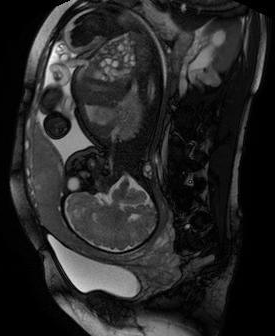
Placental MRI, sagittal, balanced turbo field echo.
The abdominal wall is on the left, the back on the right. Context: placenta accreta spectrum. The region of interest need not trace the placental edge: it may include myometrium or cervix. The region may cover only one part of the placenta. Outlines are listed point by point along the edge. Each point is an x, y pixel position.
Region of interest for placenta accreta: outline (34, 122) (55, 147) (61, 158) (59, 216) (64, 226) (74, 237) (96, 250) (119, 256) (134, 253) (144, 248) (151, 241) (162, 219) (159, 199) (153, 182) (157, 181) (166, 207) (171, 214) (174, 229) (172, 243) (176, 261) (172, 270) (167, 273) (152, 265) (138, 263) (125, 265) (94, 259) (64, 244) (40, 224) (27, 191) (26, 180) (24, 136) (27, 127).
Measurements: From top to bottom the region covers roughly 45% of the picture. It takes up about 6% of the picture's area.